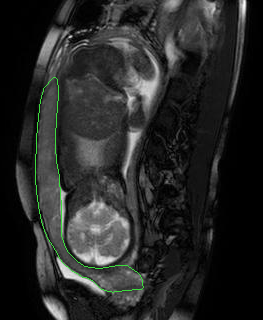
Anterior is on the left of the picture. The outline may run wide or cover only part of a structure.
MRI of the pelvis in pregnancy, sagittal plane, BTFE (balanced gradient echo), with an outline drawn in.
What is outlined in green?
The placental region of interest. It fills about 5% of the picture.